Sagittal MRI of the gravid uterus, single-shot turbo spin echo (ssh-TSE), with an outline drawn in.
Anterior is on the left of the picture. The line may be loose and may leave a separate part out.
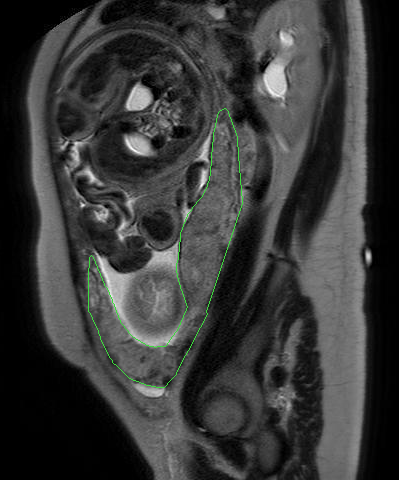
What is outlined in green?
The placental region of interest. It takes up about 6% of the picture's area.